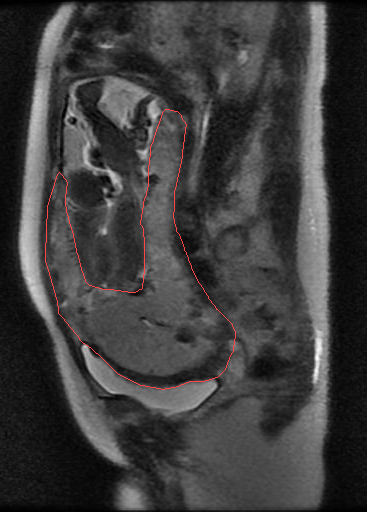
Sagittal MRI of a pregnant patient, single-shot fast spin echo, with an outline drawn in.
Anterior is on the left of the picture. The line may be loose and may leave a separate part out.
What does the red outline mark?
The placental region of interest. It spans about 55% of the picture's height. It takes up about 11% of the picture's area.